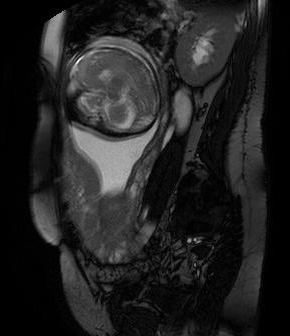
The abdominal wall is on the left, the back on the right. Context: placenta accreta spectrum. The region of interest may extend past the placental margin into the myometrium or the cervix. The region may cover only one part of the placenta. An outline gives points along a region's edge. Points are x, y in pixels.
Sagittal MRI of the gravid uterus, balanced SSFP.
Position of the region of interest for placenta accreta: outline 60,134 84,154 93,167 100,193 108,197 132,189 147,168 136,213 136,250 125,262 92,255 71,228 61,191.
The region spans about 40% of the picture's height. It takes up about 6% of the picture's area.